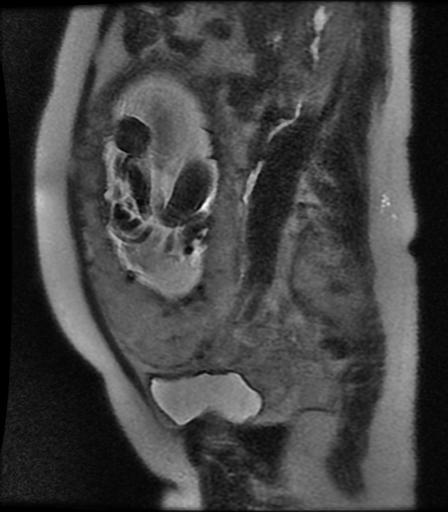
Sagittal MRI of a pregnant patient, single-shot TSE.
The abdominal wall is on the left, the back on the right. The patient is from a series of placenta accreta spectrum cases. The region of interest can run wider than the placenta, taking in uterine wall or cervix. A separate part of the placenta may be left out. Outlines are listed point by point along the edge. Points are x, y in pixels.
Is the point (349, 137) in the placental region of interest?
No.
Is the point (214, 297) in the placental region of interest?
Yes, it lies within the region.
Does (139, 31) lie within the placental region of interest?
No, it is outside.
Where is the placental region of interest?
Placental region of interest: outline 106,103 98,150 105,228 115,242 120,267 164,303 186,299 202,273 209,210 220,170 220,135 238,167 241,251 236,296 228,340 212,360 170,368 147,360 118,333 101,296 79,207 79,166 93,115.